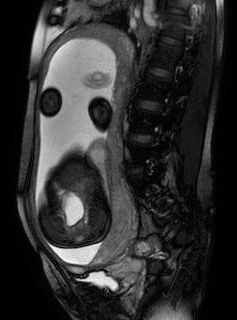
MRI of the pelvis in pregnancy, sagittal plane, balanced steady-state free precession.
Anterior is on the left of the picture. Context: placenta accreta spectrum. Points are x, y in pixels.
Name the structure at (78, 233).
Fetal trunk.
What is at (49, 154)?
Amniotic fluid.
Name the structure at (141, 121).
Maternal vertebral body.